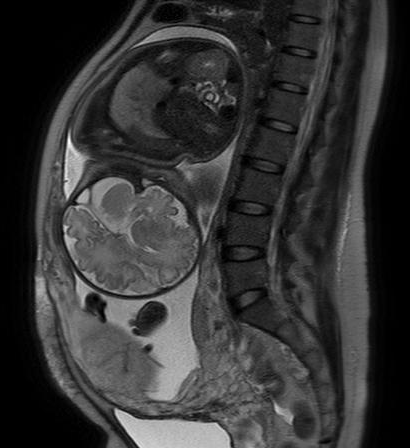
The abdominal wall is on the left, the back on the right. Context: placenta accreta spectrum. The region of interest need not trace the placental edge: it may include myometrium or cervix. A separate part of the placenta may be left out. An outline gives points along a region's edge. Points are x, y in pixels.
MRI of the pelvis in pregnancy, sagittal plane, single-shot turbo spin echo.
Position of the placenta accreta region of interest: outline (69, 277) (74, 298) (82, 310) (140, 343) (155, 364) (157, 374) (154, 383) (143, 389) (146, 395) (179, 404) (154, 416) (117, 407) (81, 373) (62, 335) (56, 312).
- The region takes up about 4% of the picture's area.
- At its thickest the region measures about 35% of its long extent.